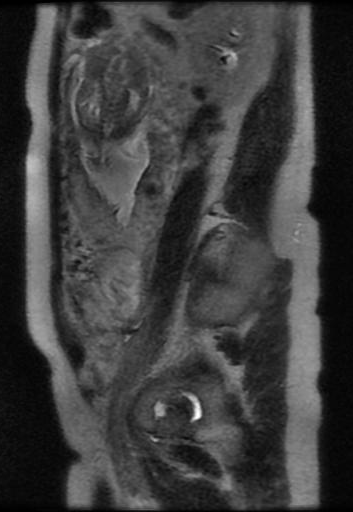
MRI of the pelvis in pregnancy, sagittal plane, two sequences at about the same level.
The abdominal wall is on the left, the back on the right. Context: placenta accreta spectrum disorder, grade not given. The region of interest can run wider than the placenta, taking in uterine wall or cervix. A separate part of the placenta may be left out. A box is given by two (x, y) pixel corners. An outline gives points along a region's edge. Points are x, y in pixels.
Image 1, single-shot turbo spin echo: placental region of interest, outline (167, 123) (177, 158) (137, 321) (127, 339) (112, 344) (83, 337) (62, 289) (63, 171) (76, 154) (124, 229) (150, 155) (147, 136).
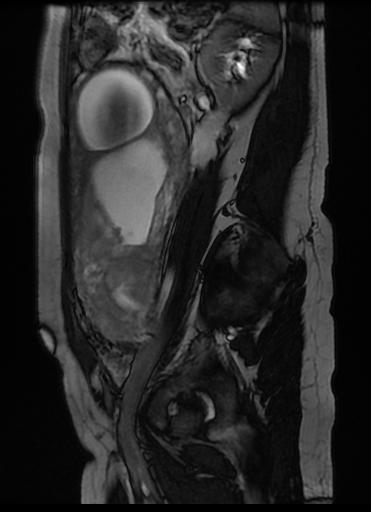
Image 2, balanced SSFP: region of interest, box (76, 171)-(173, 346).